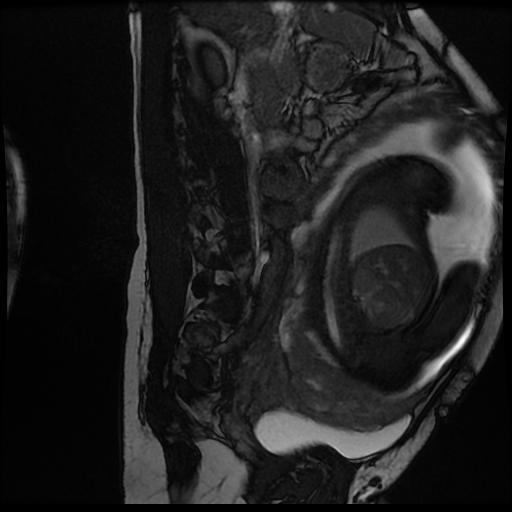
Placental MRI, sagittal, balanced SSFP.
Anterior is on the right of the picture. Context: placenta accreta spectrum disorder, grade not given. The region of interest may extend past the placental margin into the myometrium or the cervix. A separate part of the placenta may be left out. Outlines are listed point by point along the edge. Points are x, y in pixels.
From top to bottom the region of interest for placenta accreta covers roughly 35% of the picture.
Position of the region of interest for placenta accreta: outline 305,252 290,265 275,304 253,336 231,399 240,415 265,409 355,432 385,427 417,402 432,380 404,396 378,396 360,389 329,363 314,345 304,316.